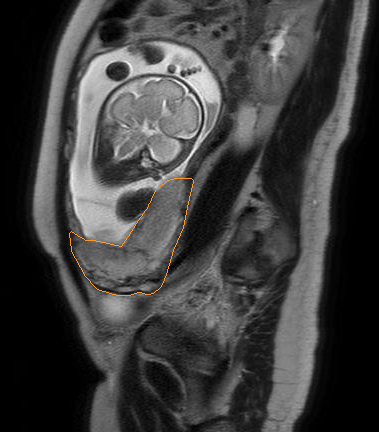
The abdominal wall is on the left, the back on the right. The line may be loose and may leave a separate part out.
Sagittal MRI of a pregnant patient, single-shot turbo spin echo (ssh-TSE), with an outline drawn in.
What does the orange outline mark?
The placental region of interest. From top to bottom the region covers roughly 25% of the picture.